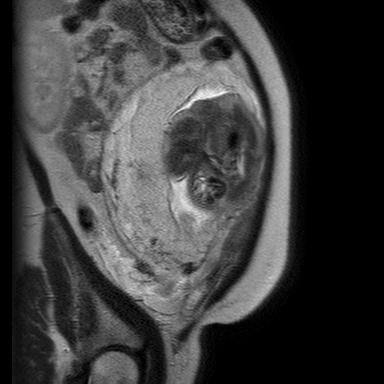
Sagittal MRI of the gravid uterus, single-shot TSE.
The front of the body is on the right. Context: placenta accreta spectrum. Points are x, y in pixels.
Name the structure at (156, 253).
Placenta.
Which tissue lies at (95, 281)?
Iliopsoas muscle.
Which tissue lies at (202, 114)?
Fetal limb.
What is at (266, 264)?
Subcutaneous fat.
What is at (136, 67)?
Maternal bowel.